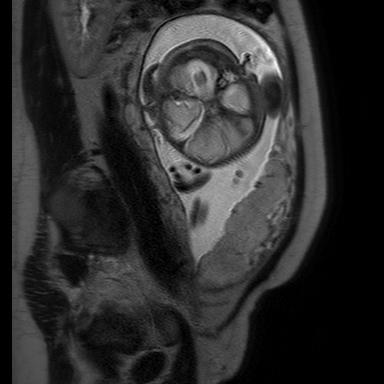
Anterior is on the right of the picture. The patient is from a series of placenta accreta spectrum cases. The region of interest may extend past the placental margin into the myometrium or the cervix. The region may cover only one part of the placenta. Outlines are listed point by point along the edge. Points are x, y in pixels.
Sagittal MRI of the gravid uterus, single-shot TSE.
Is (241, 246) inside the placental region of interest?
Yes.
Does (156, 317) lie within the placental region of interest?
No, it is outside.
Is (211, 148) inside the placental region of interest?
No.
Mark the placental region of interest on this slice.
Placental region of interest: outline 284,132 276,134 260,186 237,205 218,248 200,263 199,288 222,288 246,279 271,256 286,232 298,161.